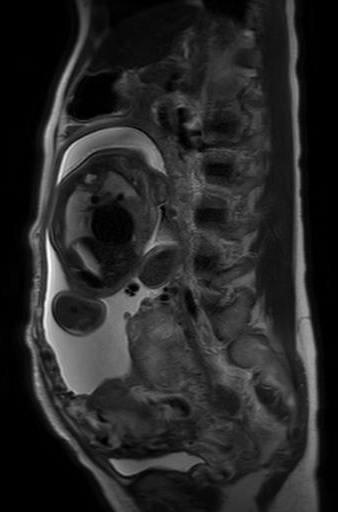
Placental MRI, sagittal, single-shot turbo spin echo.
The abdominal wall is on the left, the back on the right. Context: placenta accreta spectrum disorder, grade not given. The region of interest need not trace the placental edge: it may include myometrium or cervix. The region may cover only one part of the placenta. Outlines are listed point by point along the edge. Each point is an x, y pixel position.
Region of interest for placenta accreta: outline 174,294 198,344 215,411 239,422 244,432 243,453 227,468 208,465 190,450 126,457 91,448 56,400 55,388 91,396 102,382 123,377 133,361 131,321 146,305.
- At its thickest the region measures about 50% of its long extent.
- It takes up about 10% of the picture's area.